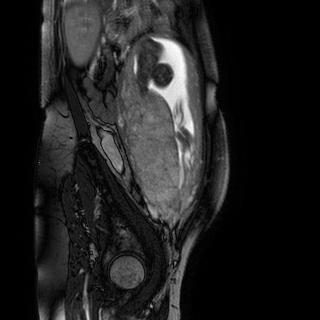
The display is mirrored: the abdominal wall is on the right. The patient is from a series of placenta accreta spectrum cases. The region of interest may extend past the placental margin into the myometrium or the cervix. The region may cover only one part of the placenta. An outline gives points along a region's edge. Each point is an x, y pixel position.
MRI of the pelvis in pregnancy, sagittal plane, BTFE (balanced gradient echo).
Measurements: The placenta accreta region of interest fills about 6% of the picture. It spans about 50% of the picture's height.
Placenta accreta region of interest: outline 129,74 119,79 117,121 148,212 170,229 196,199 194,190 181,190 176,182 171,116 164,102 152,93 143,97.